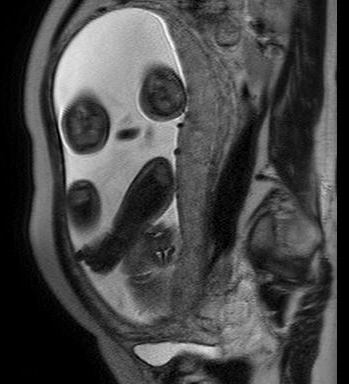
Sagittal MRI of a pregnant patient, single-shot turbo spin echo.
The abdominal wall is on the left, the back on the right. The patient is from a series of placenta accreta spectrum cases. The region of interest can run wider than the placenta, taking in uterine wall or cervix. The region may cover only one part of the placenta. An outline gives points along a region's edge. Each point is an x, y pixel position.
The region of interest for placenta accreta spans about 85% of the picture's height.
Position of the region of interest for placenta accreta: outline (165, 8) (171, 9) (195, 29) (218, 54) (231, 80) (234, 106) (229, 139) (218, 167) (208, 210) (208, 294) (213, 303) (206, 321) (195, 332) (170, 332) (174, 283) (185, 237) (179, 209) (176, 153) (188, 112) (189, 90) (182, 61) (165, 21).